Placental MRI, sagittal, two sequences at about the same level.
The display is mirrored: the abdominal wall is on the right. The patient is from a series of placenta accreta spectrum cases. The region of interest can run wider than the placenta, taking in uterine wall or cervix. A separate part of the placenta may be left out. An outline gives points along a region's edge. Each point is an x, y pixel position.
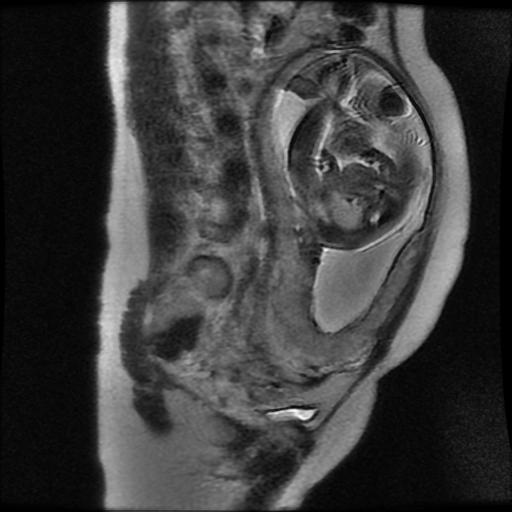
Image 1, single-shot turbo spin echo (ssh-TSE): placental region of interest, outline (261, 101) (254, 113) (254, 144) (270, 209) (272, 246) (255, 291) (251, 348) (258, 367) (269, 377) (309, 383) (322, 373) (343, 370) (362, 355) (406, 280) (421, 233) (413, 234) (406, 243) (368, 308) (341, 332) (319, 335) (311, 306) (315, 263) (302, 253) (278, 168) (268, 107).
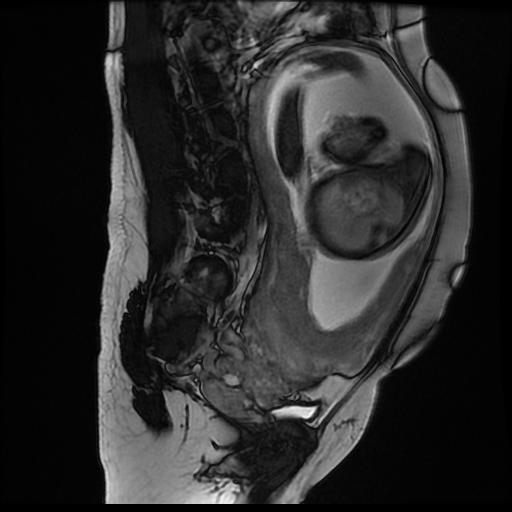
Image 2, balanced turbo field echo: region of interest, outline (266, 140) (272, 215) (241, 313) (242, 341) (231, 351) (250, 371) (283, 383) (314, 384) (330, 373) (352, 375) (362, 370) (414, 285) (424, 240) (407, 251) (380, 295) (351, 327) (322, 332) (309, 313) (306, 275) (296, 254) (286, 189) (267, 152).